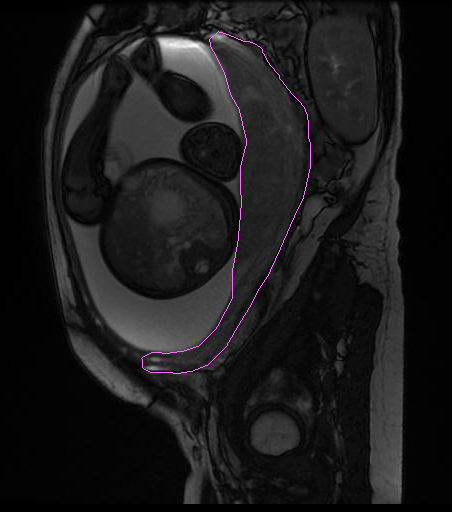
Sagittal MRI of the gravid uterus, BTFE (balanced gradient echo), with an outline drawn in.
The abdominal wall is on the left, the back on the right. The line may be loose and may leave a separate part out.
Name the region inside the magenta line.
The placenta accreta region of interest. It takes up about 7% of the picture's area. It is at most about 20% as thick as it is long.